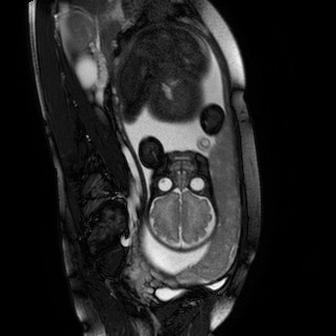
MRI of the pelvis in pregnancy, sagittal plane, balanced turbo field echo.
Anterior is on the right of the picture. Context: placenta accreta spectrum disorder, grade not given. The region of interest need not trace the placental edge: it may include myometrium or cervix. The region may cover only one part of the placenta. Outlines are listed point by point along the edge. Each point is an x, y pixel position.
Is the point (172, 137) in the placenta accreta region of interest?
No, it is outside.
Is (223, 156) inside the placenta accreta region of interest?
Yes.
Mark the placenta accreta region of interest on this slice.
Placenta accreta region of interest: outline 228,112 210,157 212,180 220,213 217,231 207,250 198,260 188,269 173,276 173,280 178,286 206,284 222,277 232,269 240,231 241,191.